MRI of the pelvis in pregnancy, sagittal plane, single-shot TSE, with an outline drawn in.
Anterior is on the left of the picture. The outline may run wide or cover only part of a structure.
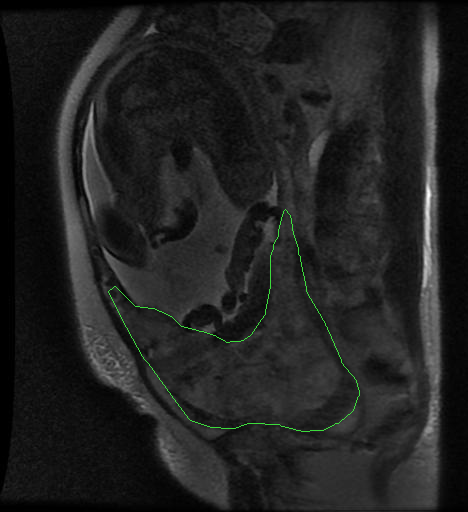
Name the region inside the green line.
The region of interest for placenta accreta. From top to bottom the region covers roughly 45% of the picture.